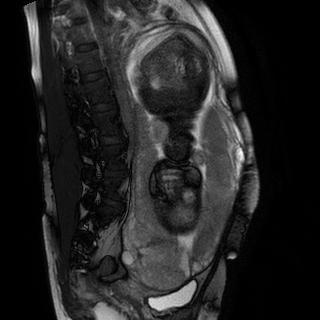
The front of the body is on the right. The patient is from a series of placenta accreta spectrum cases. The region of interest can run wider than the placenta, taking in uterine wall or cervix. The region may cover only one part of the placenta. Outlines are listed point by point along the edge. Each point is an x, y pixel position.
Sagittal MRI of a pregnant patient, balanced steady-state free precession.
From top to bottom the region of interest for placenta accreta covers roughly 60% of the picture.
Region of interest for placenta accreta: outline 213,103 202,128 207,175 204,209 188,257 164,235 146,194 146,176 155,151 146,133 143,110 135,105 136,142 121,259 134,279 155,291 170,291 209,265 230,215 246,158 240,133 224,108.